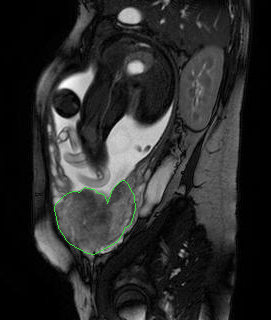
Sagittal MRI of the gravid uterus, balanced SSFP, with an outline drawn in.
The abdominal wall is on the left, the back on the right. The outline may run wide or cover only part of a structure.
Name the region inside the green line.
The region of interest for placenta accreta. It spans about 20% of the picture's height.